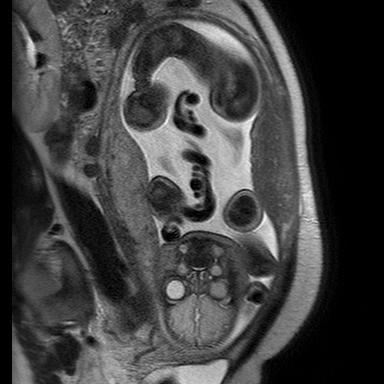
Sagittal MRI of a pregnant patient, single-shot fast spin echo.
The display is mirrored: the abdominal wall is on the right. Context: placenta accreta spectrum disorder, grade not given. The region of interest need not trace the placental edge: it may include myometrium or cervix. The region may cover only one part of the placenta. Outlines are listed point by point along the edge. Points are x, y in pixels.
Placenta accreta region of interest: outline (109, 118) (103, 121) (99, 149) (100, 202) (148, 293) (157, 321) (152, 275) (156, 239) (144, 200) (145, 165) (130, 133).
- From top to bottom the region covers roughly 55% of the picture.
- It takes up about 4% of the picture's area.